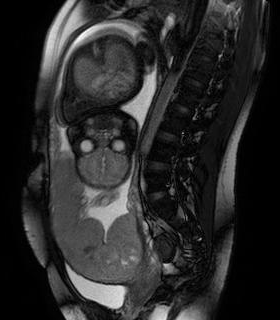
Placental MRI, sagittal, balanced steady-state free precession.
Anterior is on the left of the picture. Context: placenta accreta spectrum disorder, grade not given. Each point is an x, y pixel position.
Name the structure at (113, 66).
Fetal trunk.
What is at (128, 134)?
Fetal face or neck.
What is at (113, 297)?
Maternal bladder.
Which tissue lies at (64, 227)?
Placenta.